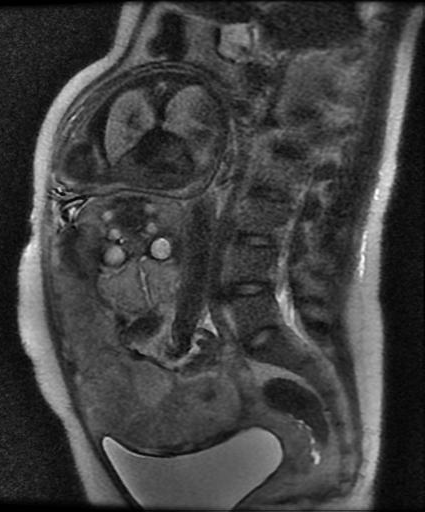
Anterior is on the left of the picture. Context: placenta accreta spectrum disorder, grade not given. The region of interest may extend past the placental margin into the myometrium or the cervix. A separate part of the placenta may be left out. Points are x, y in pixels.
Sagittal MRI of a pregnant patient.
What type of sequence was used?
Single-shot TSE.
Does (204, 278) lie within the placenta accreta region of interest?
No, it is outside.
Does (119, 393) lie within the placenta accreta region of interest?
Yes, it is inside.